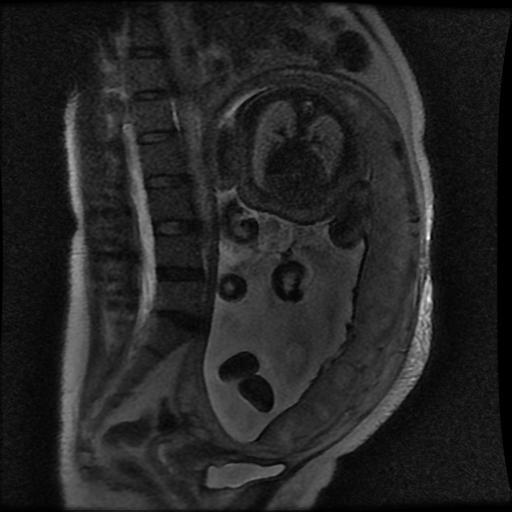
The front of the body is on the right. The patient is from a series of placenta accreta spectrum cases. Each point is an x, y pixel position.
MRI of the pelvis in pregnancy, sagittal plane, single-shot fast spin echo.
Maternal bowel: (349, 49).
Maternal vertebral body: (181, 181).
Placenta: (404, 228).
Amniotic fluid: (235, 325) and (295, 360).